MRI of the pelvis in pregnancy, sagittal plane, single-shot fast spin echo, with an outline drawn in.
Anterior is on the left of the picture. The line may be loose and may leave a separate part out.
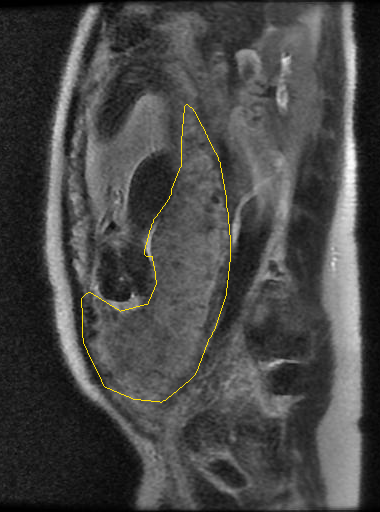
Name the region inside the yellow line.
The placenta accreta region of interest. It is at most about 30% as thick as it is long. It fills about 11% of the picture.